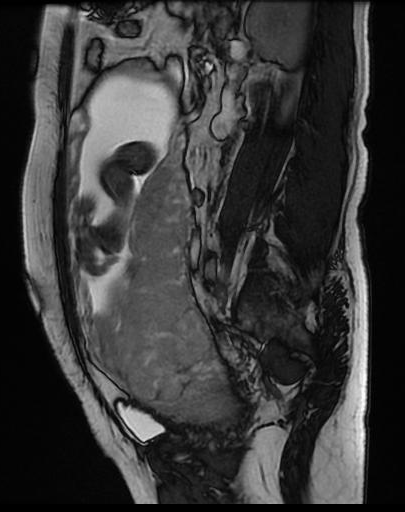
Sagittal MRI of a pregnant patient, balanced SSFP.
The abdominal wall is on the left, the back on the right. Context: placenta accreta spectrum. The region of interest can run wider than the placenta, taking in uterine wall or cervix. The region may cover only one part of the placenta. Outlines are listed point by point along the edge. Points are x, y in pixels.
Position of the placenta accreta region of interest: outline 179,140 189,283 216,345 223,382 232,390 229,412 199,421 142,403 91,361 91,319 97,313 116,317 124,296 140,194.
Measurements: The region is at most about 40% as thick as it is long.